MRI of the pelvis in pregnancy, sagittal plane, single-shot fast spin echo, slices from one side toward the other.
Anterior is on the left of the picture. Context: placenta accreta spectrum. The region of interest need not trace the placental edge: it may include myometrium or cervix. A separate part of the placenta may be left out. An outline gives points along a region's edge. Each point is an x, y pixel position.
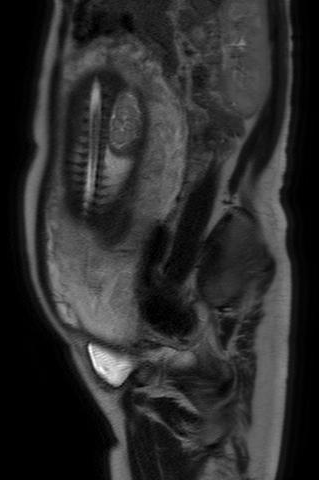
Image 1: placental region of interest, outline (148, 55) (184, 109) (184, 166) (177, 206) (145, 248) (131, 346) (103, 340) (63, 316) (47, 287) (44, 210) (52, 182) (58, 204) (95, 249) (115, 251) (133, 237) (149, 133) (136, 64).
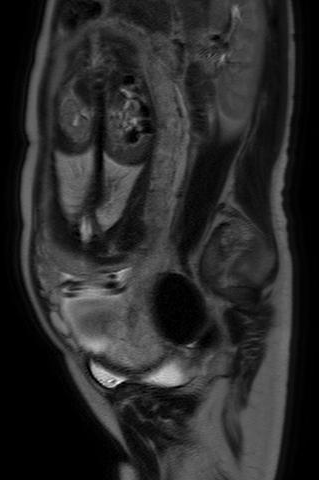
Image 2: region of interest, outline (150, 44) (155, 45) (174, 77) (183, 105) (188, 152) (170, 212) (166, 249) (143, 295) (143, 308) (165, 360) (136, 371) (114, 367) (102, 357) (122, 343) (130, 290) (149, 234) (150, 203) (161, 159) (162, 114) (152, 82).
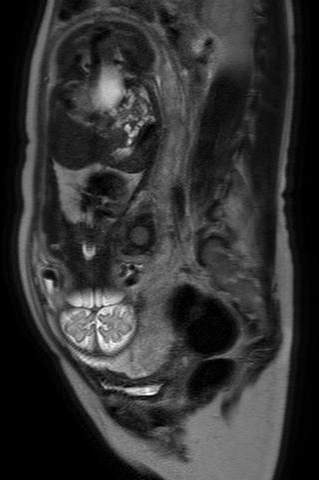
Image 3: region of interest, outline (165, 43) (183, 84) (182, 142) (171, 199) (178, 237) (178, 266) (176, 281) (165, 305) (170, 330) (170, 356) (163, 369) (150, 378) (127, 378) (117, 373) (116, 363) (134, 345) (141, 314) (138, 294) (160, 252) (164, 230) (160, 162) (168, 129) (163, 83).
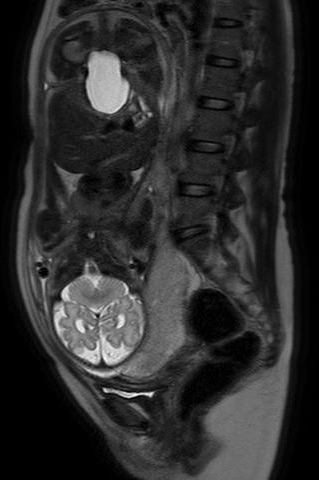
Image 4: region of interest, outline (158, 162) (167, 171) (169, 231) (175, 247) (196, 269) (198, 285) (187, 298) (186, 331) (193, 350) (187, 366) (168, 383) (142, 384) (121, 381) (147, 341) (147, 288) (156, 241).
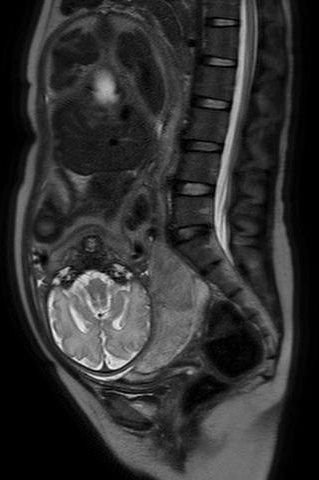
Image 5: region of interest, outline (159, 39) (179, 73) (180, 87) (174, 138) (163, 178) (162, 236) (171, 251) (208, 287) (196, 340) (196, 351) (205, 362) (198, 368) (175, 376) (146, 383) (124, 383) (123, 380) (152, 345) (156, 327) (151, 287) (153, 163) (164, 129) (168, 98).
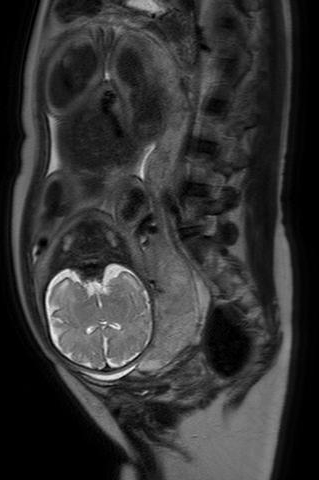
Image 6: region of interest, outline (144, 28) (153, 32) (173, 59) (189, 101) (188, 123) (171, 175) (167, 211) (176, 245) (199, 276) (209, 299) (190, 354) (162, 379) (131, 383) (120, 377) (135, 371) (141, 356) (154, 342) (154, 285) (145, 246) (156, 219) (156, 206) (145, 171) (164, 135) (169, 113) (162, 80) (131, 30).
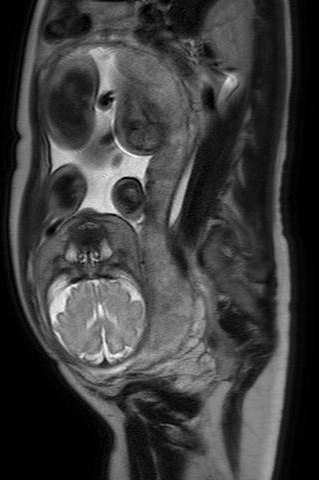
Image 7: region of interest, outline (124, 46) (157, 55) (183, 80) (197, 114) (195, 147) (165, 220) (165, 249) (201, 298) (205, 332) (188, 354) (138, 372) (130, 367) (153, 331) (144, 266) (150, 160) (163, 149) (168, 121) (162, 98) (117, 68).
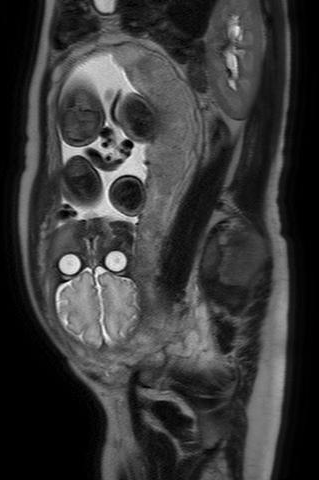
Image 8: region of interest, outline (125, 34) (153, 43) (178, 67) (193, 92) (204, 128) (199, 164) (177, 204) (163, 249) (171, 321) (161, 350) (135, 356) (131, 353) (145, 320) (145, 296) (136, 263) (150, 195) (152, 148) (161, 133) (159, 115) (152, 103) (115, 55) (115, 41).
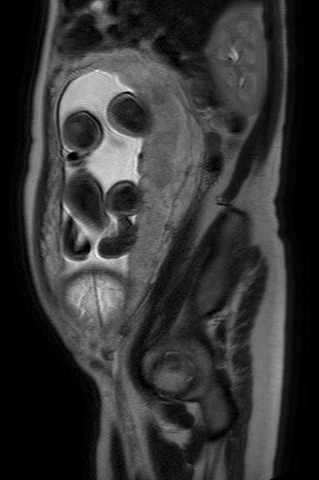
Image 9: region of interest, outline (125, 47) (152, 55) (187, 81) (205, 146) (195, 198) (148, 301) (130, 322) (129, 254) (152, 109) (129, 83) (92, 60).
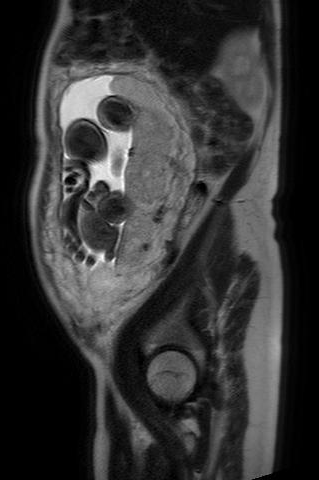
Image 10: region of interest, outline (123, 59) (156, 75) (193, 143) (191, 193) (173, 244) (128, 302) (118, 302) (116, 256) (131, 210) (124, 179) (138, 129) (136, 111) (109, 80).
The region is largest on image 1.